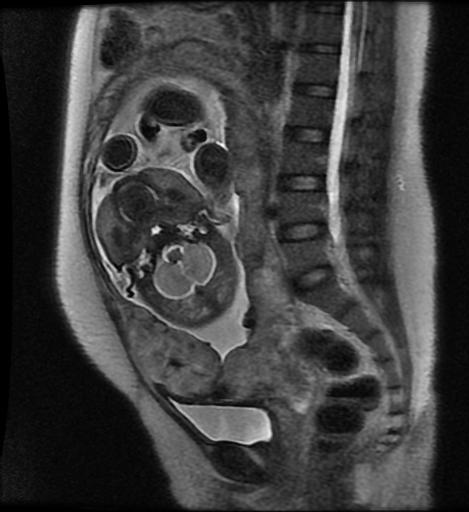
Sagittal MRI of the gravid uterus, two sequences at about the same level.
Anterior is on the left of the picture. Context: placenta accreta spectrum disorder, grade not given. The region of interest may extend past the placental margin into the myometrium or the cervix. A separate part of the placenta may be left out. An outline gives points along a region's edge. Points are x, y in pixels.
Image 1, single-shot turbo spin echo (ssh-TSE): placental region of interest, outline 219,90 239,92 263,135 274,243 294,330 309,366 306,404 295,408 271,399 179,398 157,386 130,341 117,304 140,305 172,331 206,341 222,361 254,336 256,310 237,246 242,202.
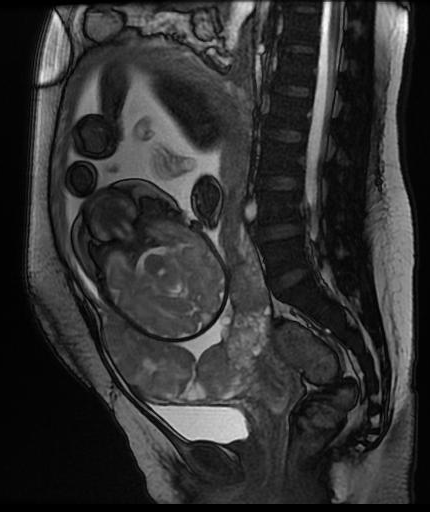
Image 2, balanced turbo field echo: region of interest, outline 215,76 235,87 251,115 243,206 246,233 256,247 273,309 270,341 299,376 302,387 289,408 267,423 217,403 168,404 135,396 103,344 103,328 93,303 103,304 148,338 186,349 198,363 204,351 227,335 232,309 231,271 220,242 225,218 219,173 222,145 219,124 205,92.